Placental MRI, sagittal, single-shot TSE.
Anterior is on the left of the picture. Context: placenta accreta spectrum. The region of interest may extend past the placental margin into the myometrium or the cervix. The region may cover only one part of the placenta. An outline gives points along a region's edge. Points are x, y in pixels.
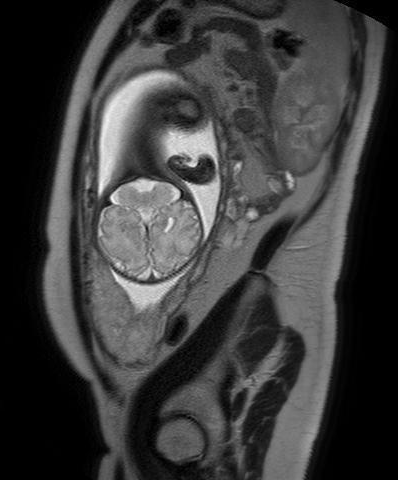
Placenta accreta region of interest: outline (85, 245) (94, 246) (113, 281) (123, 291) (133, 315) (180, 298) (169, 317) (155, 355) (141, 366) (120, 364) (109, 354) (98, 334) (85, 295).
The region spans about 25% of the picture's height.